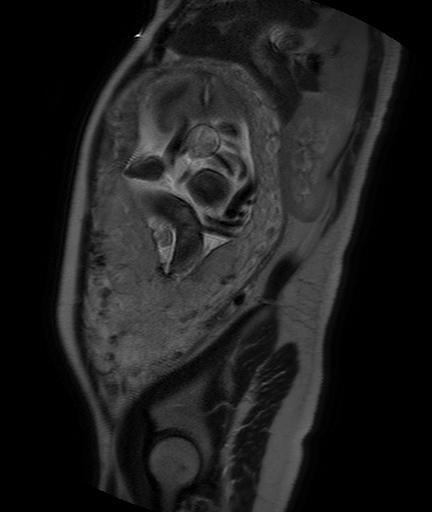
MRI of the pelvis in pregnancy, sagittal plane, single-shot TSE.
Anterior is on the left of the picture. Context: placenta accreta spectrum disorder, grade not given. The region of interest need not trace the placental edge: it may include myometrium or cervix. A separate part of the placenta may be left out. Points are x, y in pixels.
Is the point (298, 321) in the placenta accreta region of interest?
No, it lies outside the region.
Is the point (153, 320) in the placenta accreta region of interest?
Yes, it lies within the region.
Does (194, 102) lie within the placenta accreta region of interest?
No, it lies outside the region.